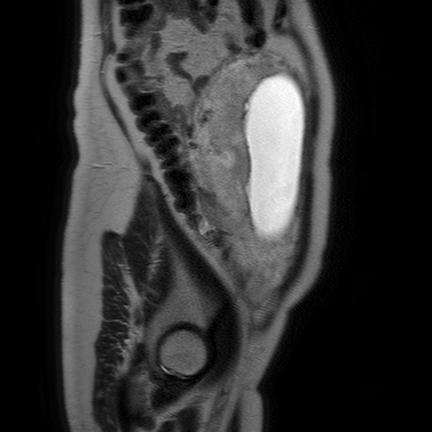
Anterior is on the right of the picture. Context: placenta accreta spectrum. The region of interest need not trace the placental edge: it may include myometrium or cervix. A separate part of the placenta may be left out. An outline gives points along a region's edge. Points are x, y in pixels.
Placental MRI, sagittal.
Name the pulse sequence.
Single-shot TSE.
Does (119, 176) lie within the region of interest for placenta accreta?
No, it is outside.
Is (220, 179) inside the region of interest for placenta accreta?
Yes, it is inside.
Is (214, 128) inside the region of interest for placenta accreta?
Yes, it lies within the region.
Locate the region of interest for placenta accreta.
Region of interest for placenta accreta: outline 267,51 240,53 219,63 194,106 188,150 197,199 251,303 269,292 285,271 295,231 295,214 279,237 260,243 242,189 247,179 242,110 258,80 285,68 284,57.